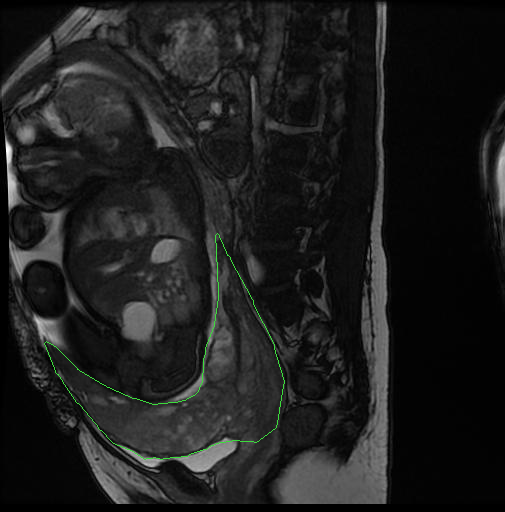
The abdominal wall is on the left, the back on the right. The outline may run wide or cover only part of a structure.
MRI of the pelvis in pregnancy, sagittal plane, BTFE (balanced gradient echo), with an outline drawn in.
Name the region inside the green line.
The placenta accreta region of interest. It takes up about 7% of the picture's area.